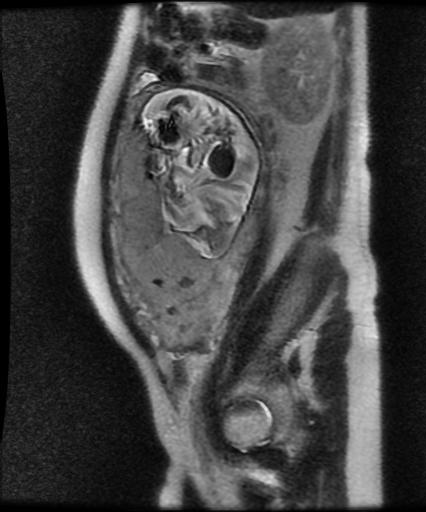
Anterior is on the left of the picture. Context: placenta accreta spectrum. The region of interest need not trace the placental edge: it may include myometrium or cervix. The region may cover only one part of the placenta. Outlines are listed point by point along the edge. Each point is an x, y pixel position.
Placental MRI, sagittal, single-shot turbo spin echo.
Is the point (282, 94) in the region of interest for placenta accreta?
No.
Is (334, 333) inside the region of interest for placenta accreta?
No, it is outside.
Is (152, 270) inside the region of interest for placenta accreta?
Yes, it is inside.
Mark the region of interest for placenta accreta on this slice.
Region of interest for placenta accreta: outline 136,117 146,141 144,175 154,180 167,237 176,238 206,260 221,261 239,248 253,222 233,297 210,349 159,345 145,332 118,289 110,252 113,167.